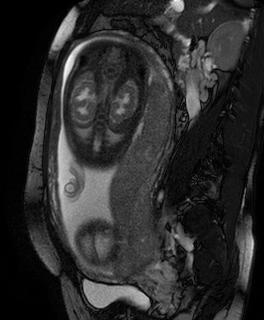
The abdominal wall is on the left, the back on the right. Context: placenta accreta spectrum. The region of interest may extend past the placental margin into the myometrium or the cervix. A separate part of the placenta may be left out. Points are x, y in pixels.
Placental MRI, sagittal, balanced SSFP.
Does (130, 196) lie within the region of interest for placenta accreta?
Yes, it is inside.
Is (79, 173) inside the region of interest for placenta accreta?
No, it is outside.
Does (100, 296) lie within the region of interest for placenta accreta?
No.